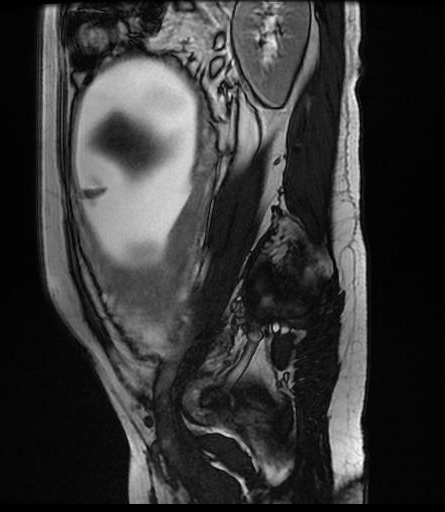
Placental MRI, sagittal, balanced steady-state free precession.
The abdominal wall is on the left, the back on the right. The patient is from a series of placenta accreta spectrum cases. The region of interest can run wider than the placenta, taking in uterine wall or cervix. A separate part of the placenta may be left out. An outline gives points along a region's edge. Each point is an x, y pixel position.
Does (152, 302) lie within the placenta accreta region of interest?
Yes, it is inside.
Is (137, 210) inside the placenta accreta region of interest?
No, it is outside.
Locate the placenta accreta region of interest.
Placenta accreta region of interest: outline (206, 192) (195, 279) (186, 299) (193, 340) (178, 357) (137, 353) (98, 300) (83, 246) (81, 217) (113, 263) (149, 269) (162, 256) (166, 238) (190, 197).